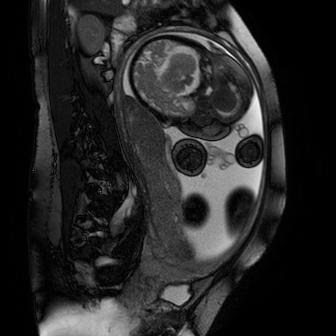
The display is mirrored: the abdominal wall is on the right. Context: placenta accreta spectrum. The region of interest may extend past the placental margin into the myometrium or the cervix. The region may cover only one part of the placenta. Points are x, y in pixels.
Sagittal MRI of a pregnant patient.
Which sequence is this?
BTFE (balanced gradient echo).
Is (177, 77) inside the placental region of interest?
No, it lies outside the region.
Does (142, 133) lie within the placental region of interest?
Yes.
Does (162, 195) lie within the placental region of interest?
Yes, it lies within the region.